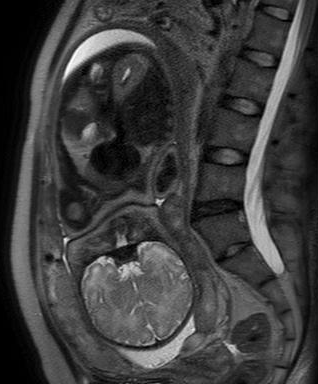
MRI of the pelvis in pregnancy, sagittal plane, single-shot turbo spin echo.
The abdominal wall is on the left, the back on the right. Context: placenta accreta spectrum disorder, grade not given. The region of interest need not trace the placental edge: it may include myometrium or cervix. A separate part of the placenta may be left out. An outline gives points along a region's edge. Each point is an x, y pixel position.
The placenta accreta region of interest fills about 8% of the picture. From top to bottom the region covers roughly 50% of the picture.
{"placenta accreta region of interest": "outline 172,193 182,197 187,208 189,230 204,248 231,295 231,322 223,340 228,365 219,378 202,383 101,377 76,353 51,312 46,290 53,269 60,257 84,323 112,350 129,364 148,370 165,365 195,331 200,300 200,285 190,258 162,215 164,202"}